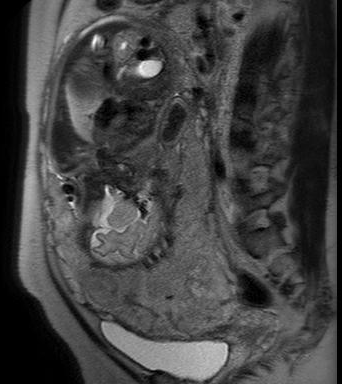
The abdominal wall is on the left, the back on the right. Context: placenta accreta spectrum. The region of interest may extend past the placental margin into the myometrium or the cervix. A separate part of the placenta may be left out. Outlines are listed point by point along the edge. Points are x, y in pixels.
Sagittal MRI of a pregnant patient.
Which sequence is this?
Single-shot TSE.
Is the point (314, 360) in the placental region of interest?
No.
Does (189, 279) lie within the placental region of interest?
Yes, it is inside.
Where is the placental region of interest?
Placental region of interest: outline (193, 103) (207, 123) (212, 206) (235, 299) (267, 313) (273, 321) (273, 334) (266, 342) (240, 345) (225, 340) (147, 338) (79, 302) (66, 285) (56, 254) (43, 189) (46, 170) (65, 189) (77, 244) (87, 264) (134, 273) (154, 269) (166, 259) (174, 233) (185, 126).